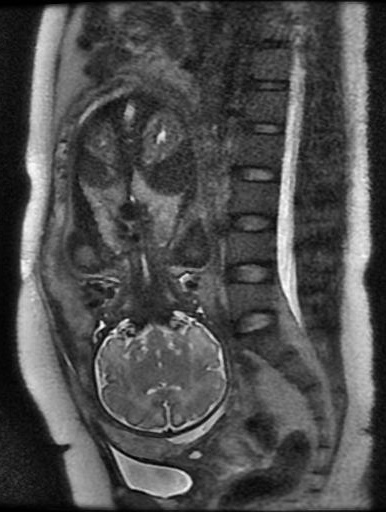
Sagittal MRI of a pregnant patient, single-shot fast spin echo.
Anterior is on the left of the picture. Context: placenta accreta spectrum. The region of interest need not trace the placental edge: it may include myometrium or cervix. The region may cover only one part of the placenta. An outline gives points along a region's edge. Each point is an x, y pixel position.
Placental region of interest: outline (70, 117) (67, 211) (61, 262) (71, 275) (104, 290) (102, 314) (94, 333) (92, 350) (97, 403) (131, 434) (156, 443) (201, 441) (221, 429) (241, 444) (247, 462) (210, 474) (183, 463) (133, 459) (110, 445) (95, 423) (74, 370) (67, 340) (50, 310) (38, 265) (47, 227) (58, 145).
Measurements: The region spans about 70% of the picture's height.